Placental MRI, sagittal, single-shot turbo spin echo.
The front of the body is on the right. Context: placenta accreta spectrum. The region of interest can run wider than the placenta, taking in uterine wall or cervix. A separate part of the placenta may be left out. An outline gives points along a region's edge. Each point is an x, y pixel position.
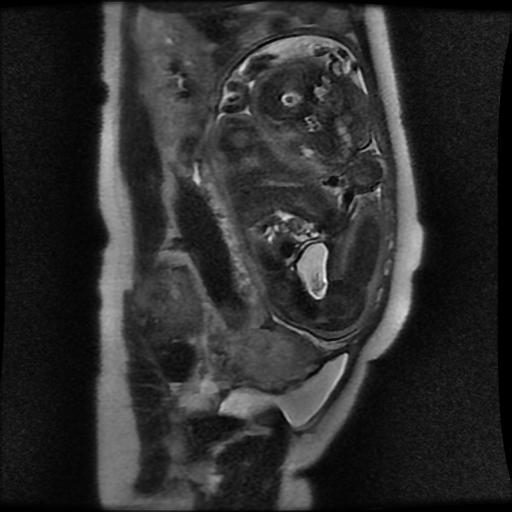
At its thickest the placental region of interest measures about 50% of its long extent. It fills about 3% of the picture.
{"placental region of interest": "outline 233,266 244,305 235,329 220,342 221,378 264,390 284,390 303,382 328,362 322,350 273,321"}